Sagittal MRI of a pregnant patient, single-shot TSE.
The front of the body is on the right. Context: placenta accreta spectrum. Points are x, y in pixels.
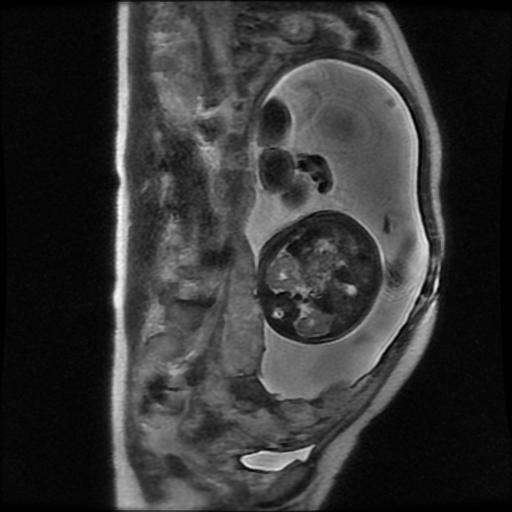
Position of the maternal bowel: (244, 28).
Position of the amniotic fluid: (328, 147) and (331, 363).
Position of the maternal vertebral body: (190, 185).
Position of the fetal trunk: (328, 224).